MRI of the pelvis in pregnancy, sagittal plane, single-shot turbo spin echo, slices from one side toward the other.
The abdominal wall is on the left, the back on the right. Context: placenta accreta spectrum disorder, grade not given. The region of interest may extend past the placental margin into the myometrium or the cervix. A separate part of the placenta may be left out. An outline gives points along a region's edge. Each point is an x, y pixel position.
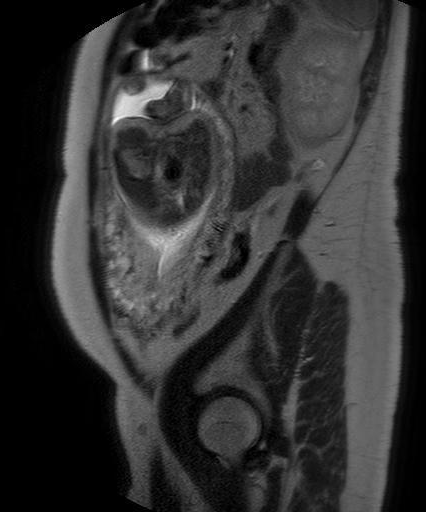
Image 1: region of interest for placenta accreta, outline (231, 176) (226, 217) (199, 287) (177, 316) (155, 332) (139, 334) (124, 318) (112, 313) (103, 257) (114, 225) (123, 214) (158, 251) (159, 279) (163, 280) (191, 248).
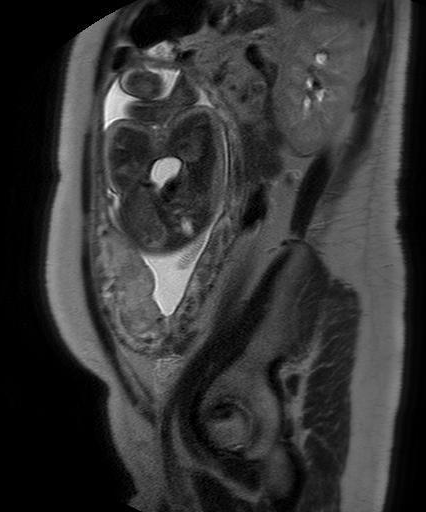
Image 2: region of interest, outline (227, 212) (234, 219) (234, 237) (214, 273) (193, 334) (168, 354) (141, 353) (121, 341) (100, 304) (92, 228) (103, 221) (136, 244) (154, 272) (152, 303) (169, 316) (191, 289) (211, 237).
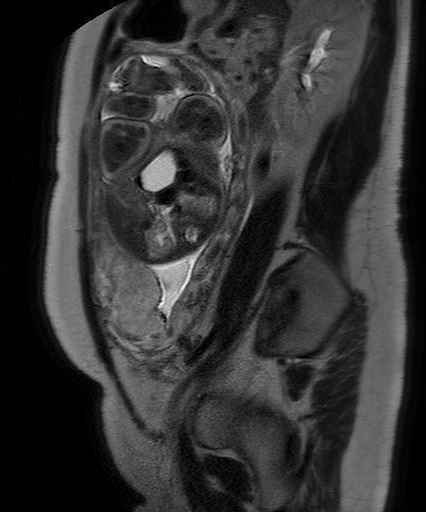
Image 3: region of interest, outline (97, 204) (117, 244) (155, 279) (157, 308) (166, 326) (203, 255) (224, 232) (228, 237) (222, 270) (200, 318) (170, 360) (141, 363) (126, 353) (108, 326) (97, 299) (92, 263) (91, 224).
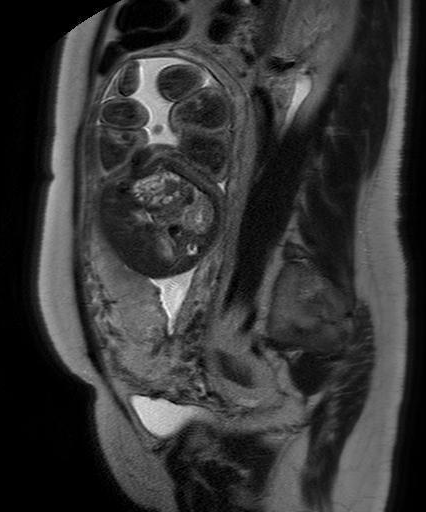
Image 4: region of interest, outline (87, 203) (93, 240) (154, 287) (172, 330) (194, 272) (224, 245) (202, 333) (205, 373) (220, 396) (178, 401) (139, 393) (116, 368) (82, 272) (79, 240).
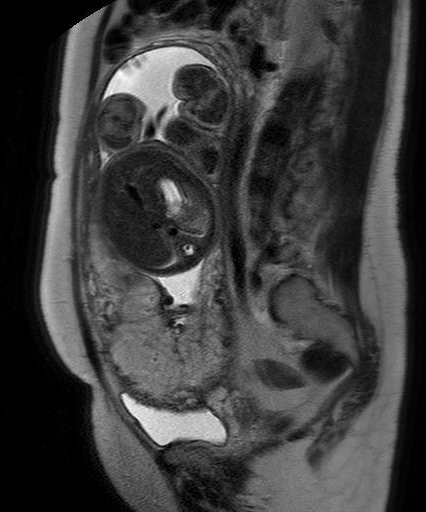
Image 5: region of interest, outline (88, 189) (105, 241) (121, 263) (157, 288) (173, 329) (185, 326) (192, 315) (202, 275) (222, 236) (234, 306) (234, 347) (225, 385) (215, 404) (186, 413) (151, 408) (126, 394) (106, 362) (94, 336) (88, 301) (83, 246).
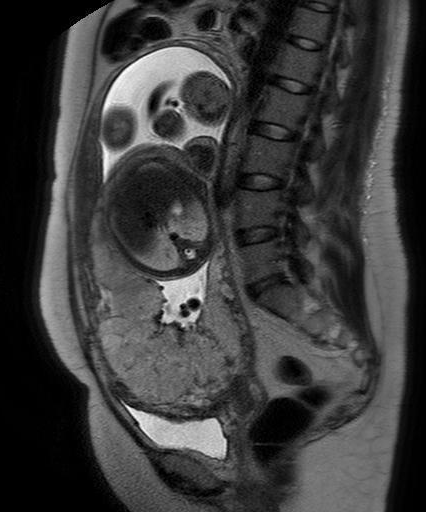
Image 6: region of interest, outline (98, 192) (98, 216) (115, 252) (164, 297) (155, 317) (158, 330) (204, 323) (212, 260) (224, 241) (255, 341) (251, 372) (259, 391) (252, 415) (236, 426) (222, 428) (214, 415) (172, 421) (128, 404) (108, 385) (76, 269) (76, 241).
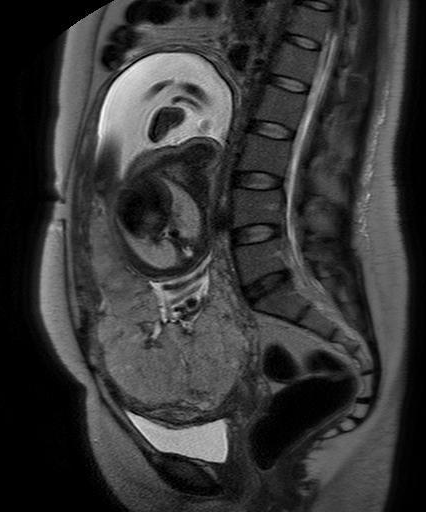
Image 7: region of interest, outline (90, 195) (126, 267) (154, 295) (161, 320) (187, 334) (206, 297) (220, 240) (231, 286) (254, 331) (264, 403) (252, 419) (239, 424) (232, 415) (171, 428) (116, 400) (103, 380) (99, 337) (84, 293) (81, 228).
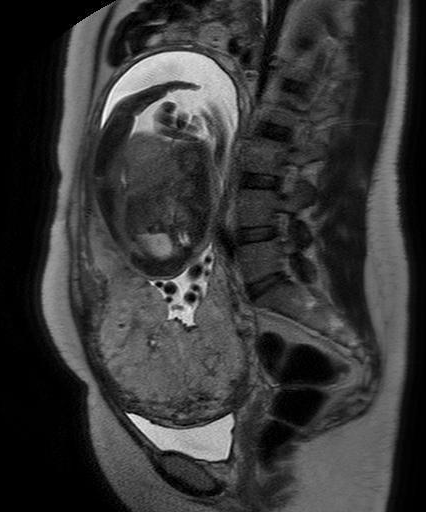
Image 8: region of interest, outline (83, 208) (122, 260) (158, 293) (166, 320) (190, 329) (205, 301) (215, 242) (255, 315) (258, 368) (270, 383) (258, 416) (248, 415) (244, 405) (179, 425) (121, 402) (87, 333) (78, 213).
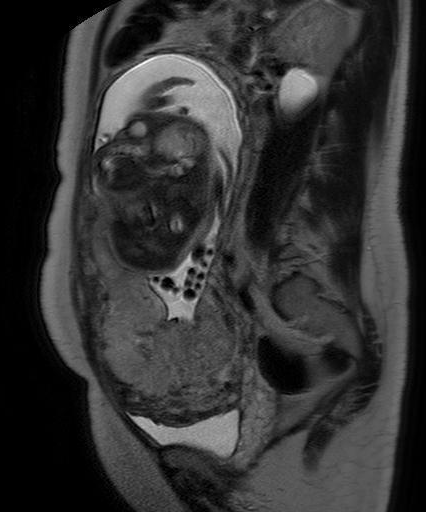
Image 9: region of interest, outline (88, 190) (106, 257) (146, 282) (165, 321) (196, 325) (208, 273) (223, 259) (253, 335) (231, 408) (186, 426) (159, 424) (130, 411) (109, 384) (86, 321) (80, 211).
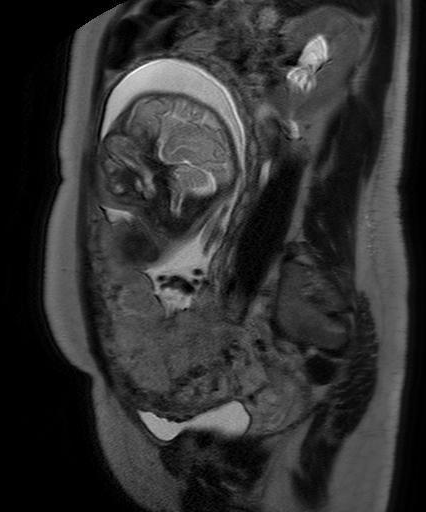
Image 10: region of interest, outline (89, 201) (106, 213) (120, 257) (164, 318) (216, 302) (229, 322) (244, 327) (265, 321) (278, 339) (299, 349) (302, 389) (283, 415) (262, 418) (235, 400) (176, 422) (139, 408) (115, 387) (88, 278).
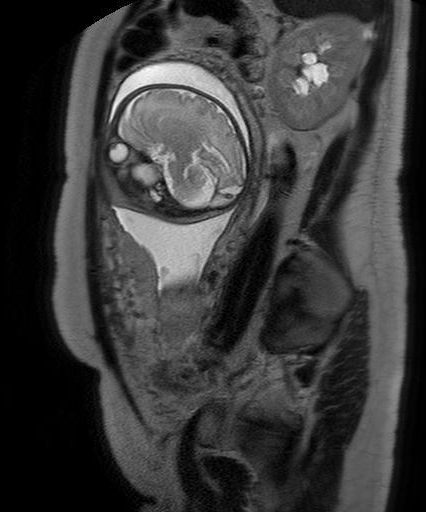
Image 11: region of interest, outline (106, 202) (152, 262) (157, 295) (160, 284) (195, 283) (224, 231) (244, 216) (240, 239) (215, 295) (198, 368) (166, 393) (156, 392) (134, 377) (121, 364) (114, 347) (99, 271) (99, 225).
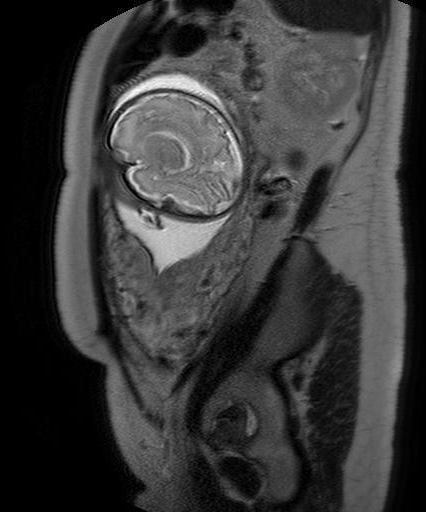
Image 12: region of interest, outline (227, 226) (239, 250) (237, 263) (197, 344) (180, 357) (149, 352) (122, 325) (113, 299) (108, 260) (119, 230) (140, 245) (157, 276) (201, 257).